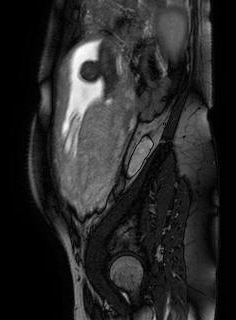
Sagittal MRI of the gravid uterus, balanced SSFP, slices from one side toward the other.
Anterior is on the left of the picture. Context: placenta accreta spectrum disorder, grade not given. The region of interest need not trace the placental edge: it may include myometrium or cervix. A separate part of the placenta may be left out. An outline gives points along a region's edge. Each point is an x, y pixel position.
Image 1: placenta accreta region of interest, outline 129,78 136,116 115,181 101,209 79,217 62,195 54,154 59,148 71,159 74,157 89,106 112,102.
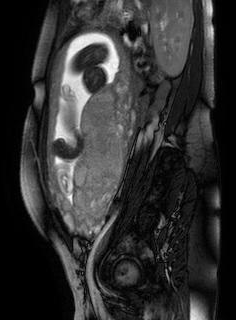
Image 2: region of interest, outline 121,81 135,83 133,142 104,222 93,236 81,236 66,227 54,201 73,207 74,178 86,152 82,114 99,90.
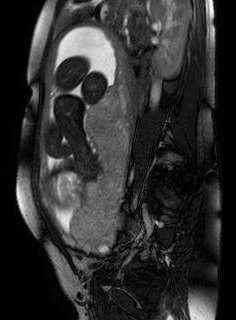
Image 3: region of interest, outline 115,82 125,96 131,138 116,239 109,252 89,254 67,244 63,237 71,231 74,211 88,200 87,183 96,184 105,171 87,128 87,118.
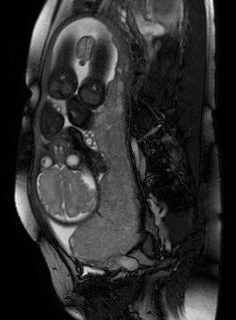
Image 4: region of interest, outline 114,80 123,81 129,88 129,135 143,238 124,254 89,263 75,256 70,237 95,218 101,207 103,180 111,169 99,148 96,123 97,115 107,110 109,83.
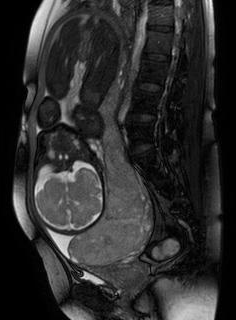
Image 5: region of interest, outline 116,83 120,87 116,121 126,152 147,186 152,217 149,237 138,258 148,265 146,278 127,289 76,265 69,250 72,239 100,225 109,213 107,122 102,108.
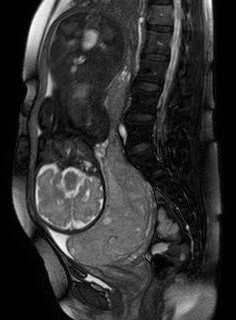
Image 6: region of interest, outline 127,70 132,75 116,129 122,160 150,187 156,202 156,228 145,254 149,270 139,291 117,284 75,258 67,248 68,240 97,224 108,207 103,158 112,137 108,92.
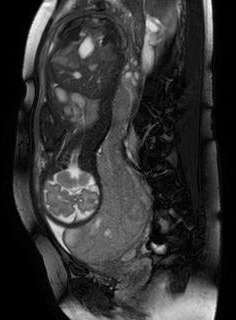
Image 7: region of interest, outline 133,52 137,90 123,155 147,183 151,227 137,256 125,264 94,265 73,253 62,237 65,230 86,225 100,213 103,181 98,151 109,135 122,72.
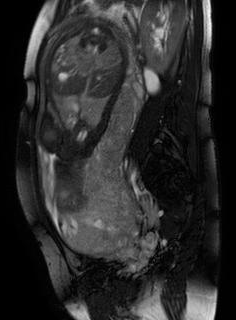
Image 8: region of interest, outline 136,63 142,74 144,97 126,147 123,170 139,209 137,246 133,260 110,261 66,245 59,217 80,216 88,208 87,169.
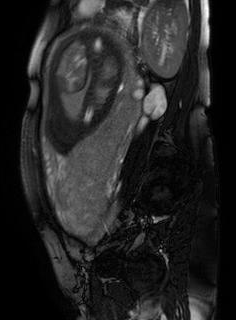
Image 9: region of interest, outline 131,57 143,81 141,117 123,163 114,223 101,242 91,245 69,234 55,216 42,168 41,137 44,135 53,158 59,160 97,132 126,86 127,61.
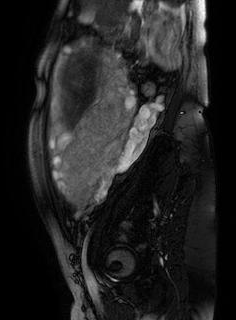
Image 10: region of interest, outline 108,50 118,56 128,77 134,97 133,118 101,200 87,211 75,213 59,198 48,173 46,120 51,90 54,81 64,130 72,131 97,99 97,84.